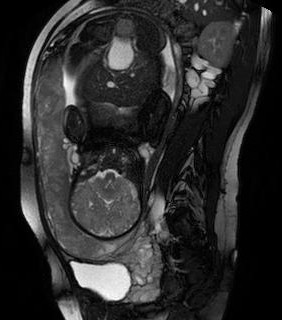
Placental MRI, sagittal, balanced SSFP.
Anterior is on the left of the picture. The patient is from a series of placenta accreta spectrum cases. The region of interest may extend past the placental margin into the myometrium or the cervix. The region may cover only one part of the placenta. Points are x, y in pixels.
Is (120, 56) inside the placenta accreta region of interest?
No, it is outside.
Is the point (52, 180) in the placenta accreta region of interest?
Yes.
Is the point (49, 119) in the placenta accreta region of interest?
Yes.